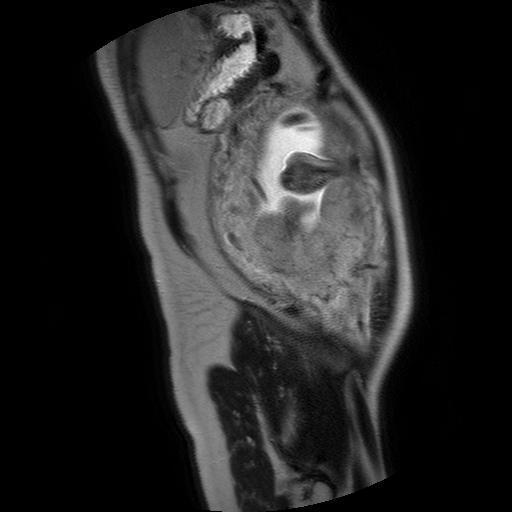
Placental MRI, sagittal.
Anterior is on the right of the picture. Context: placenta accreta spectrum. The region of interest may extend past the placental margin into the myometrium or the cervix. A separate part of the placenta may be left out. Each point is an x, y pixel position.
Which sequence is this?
Single-shot turbo spin echo.
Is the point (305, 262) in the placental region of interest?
Yes, it is inside.
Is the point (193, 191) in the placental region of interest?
No.